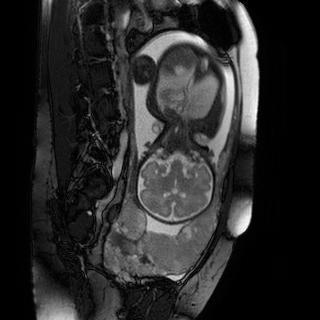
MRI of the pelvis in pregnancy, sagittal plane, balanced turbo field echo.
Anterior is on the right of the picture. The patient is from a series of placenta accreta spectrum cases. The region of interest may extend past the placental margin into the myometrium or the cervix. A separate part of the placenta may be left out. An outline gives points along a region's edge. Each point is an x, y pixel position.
The region of interest for placenta accreta takes up about 6% of the picture's area. From top to bottom the region covers roughly 35% of the picture.
Region of interest for placenta accreta: outline (224, 157) (219, 161) (213, 197) (207, 209) (174, 237) (146, 231) (143, 214) (128, 187) (122, 209) (105, 246) (107, 259) (112, 267) (128, 275) (172, 274) (190, 268) (204, 251) (215, 227) (220, 205).